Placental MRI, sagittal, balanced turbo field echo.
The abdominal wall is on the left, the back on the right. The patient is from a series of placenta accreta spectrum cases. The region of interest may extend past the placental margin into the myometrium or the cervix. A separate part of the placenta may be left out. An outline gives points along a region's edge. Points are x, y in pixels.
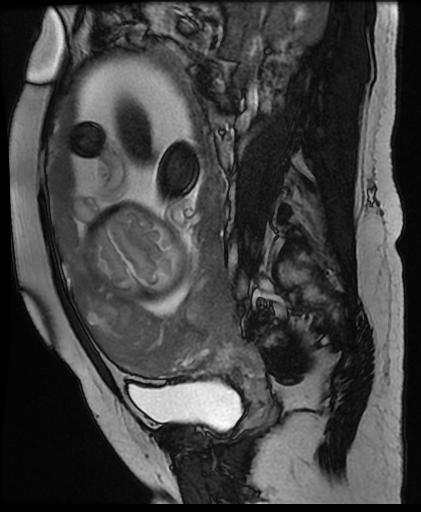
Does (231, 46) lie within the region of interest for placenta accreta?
No, it is outside.
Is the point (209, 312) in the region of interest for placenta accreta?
Yes, it lies within the region.
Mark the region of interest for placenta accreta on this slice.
Region of interest for placenta accreta: outline 69,93 74,100 67,123 70,206 86,269 114,299 158,319 173,318 196,285 199,256 194,196 210,126 214,158 227,175 224,228 234,313 263,358 263,370 247,388 234,389 219,376 194,380 183,375 148,376 128,371 100,347 75,304 57,256 44,160 52,125.